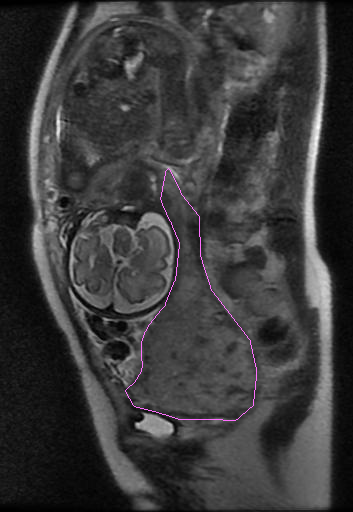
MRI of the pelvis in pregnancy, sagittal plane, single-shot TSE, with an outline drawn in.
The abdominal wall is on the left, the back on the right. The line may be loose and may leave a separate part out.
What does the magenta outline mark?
The placental region of interest. It fills about 8% of the picture. At its thickest the region measures about 40% of its long extent.